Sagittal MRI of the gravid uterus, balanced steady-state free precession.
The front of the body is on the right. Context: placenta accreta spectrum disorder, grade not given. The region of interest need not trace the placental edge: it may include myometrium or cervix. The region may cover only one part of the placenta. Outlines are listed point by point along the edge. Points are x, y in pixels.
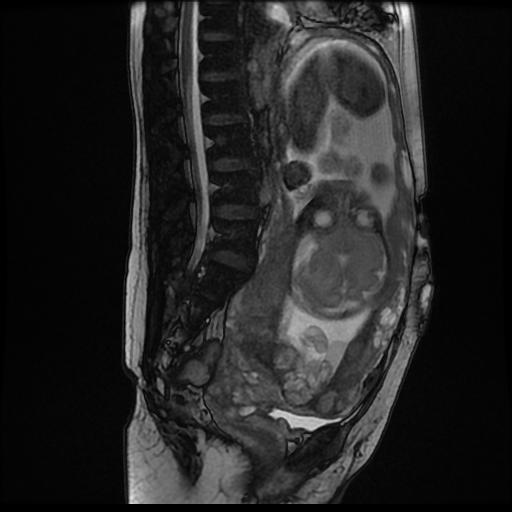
Position of the region of interest for placenta accreta: outline 399,186 385,290 334,374 310,393 294,368 294,349 280,342 292,218 288,200 274,190 260,259 226,308 206,394 214,418 241,417 270,406 300,416 335,418 351,406 403,317 409,199.
The region takes up about 7% of the picture's area.